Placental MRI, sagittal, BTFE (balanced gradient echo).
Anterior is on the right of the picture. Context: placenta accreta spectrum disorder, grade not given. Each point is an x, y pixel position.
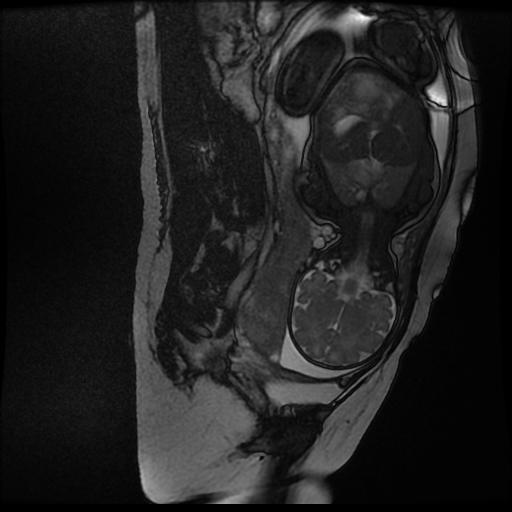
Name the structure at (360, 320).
Fetal brain.
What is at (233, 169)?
Paraspinal muscle.
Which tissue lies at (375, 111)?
Fetal trunk.
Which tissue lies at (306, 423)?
Pubic bone.
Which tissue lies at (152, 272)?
Subcutaneous fat.